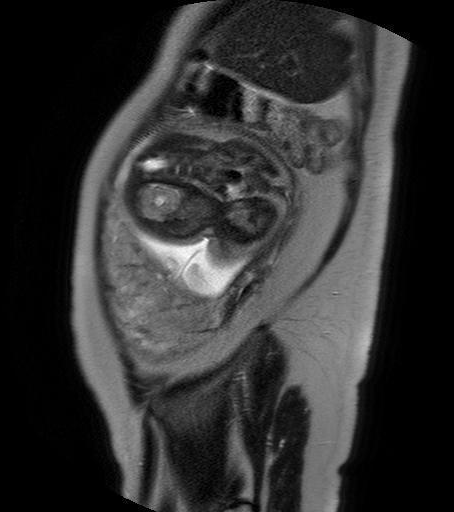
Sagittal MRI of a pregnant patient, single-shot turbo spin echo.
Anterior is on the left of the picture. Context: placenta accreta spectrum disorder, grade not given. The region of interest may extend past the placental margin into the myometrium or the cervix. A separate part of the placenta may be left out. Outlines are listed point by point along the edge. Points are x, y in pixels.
Placental region of interest: outline 111,192 138,244 185,291 218,297 237,282 210,339 177,359 151,361 125,339 101,255.
Measurements: At its thickest the region measures about 45% of its long extent.